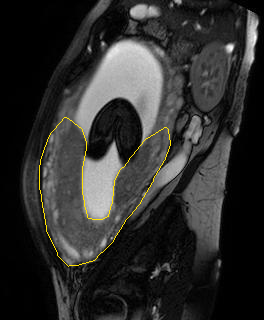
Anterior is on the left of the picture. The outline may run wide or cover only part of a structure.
Sagittal MRI of a pregnant patient, BTFE (balanced gradient echo), with an outline drawn in.
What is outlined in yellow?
The region of interest for placenta accreta. It takes up about 10% of the picture's area. From top to bottom the region covers roughly 45% of the picture.